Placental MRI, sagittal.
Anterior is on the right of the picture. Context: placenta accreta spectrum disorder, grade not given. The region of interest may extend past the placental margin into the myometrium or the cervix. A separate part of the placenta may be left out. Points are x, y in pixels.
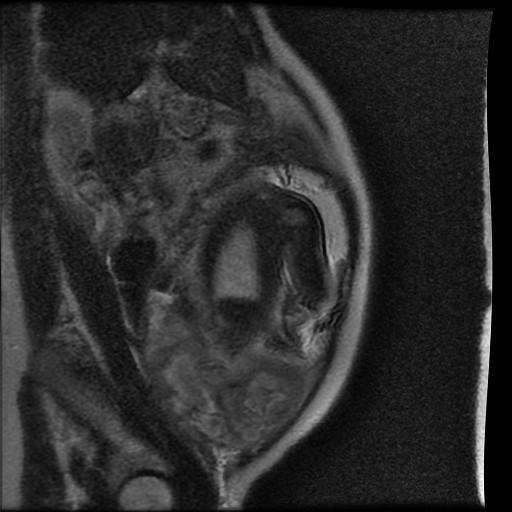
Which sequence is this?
Single-shot fast spin echo.
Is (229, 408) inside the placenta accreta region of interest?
Yes, it is inside.
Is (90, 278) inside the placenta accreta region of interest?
No, it lies outside the region.
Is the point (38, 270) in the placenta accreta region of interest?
No, it is outside.